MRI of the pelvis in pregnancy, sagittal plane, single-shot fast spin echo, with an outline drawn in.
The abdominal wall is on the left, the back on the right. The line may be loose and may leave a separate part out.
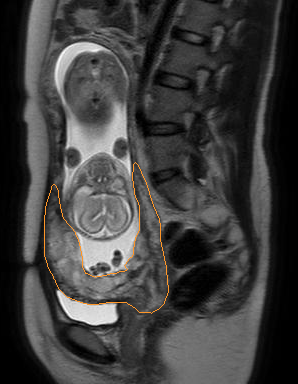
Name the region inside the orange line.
The placenta accreta region of interest. It spans about 40% of the picture's height.